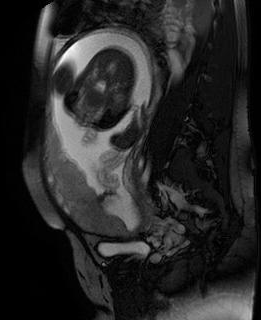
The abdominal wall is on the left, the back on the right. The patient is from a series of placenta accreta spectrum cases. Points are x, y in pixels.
Sagittal MRI of the gravid uterus, BTFE (balanced gradient echo).
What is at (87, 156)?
Amniotic fluid.
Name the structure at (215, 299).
Subcutaneous fat.
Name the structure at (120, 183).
Umbilical cord.
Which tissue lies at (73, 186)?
Placenta.
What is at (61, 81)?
Fetal limb.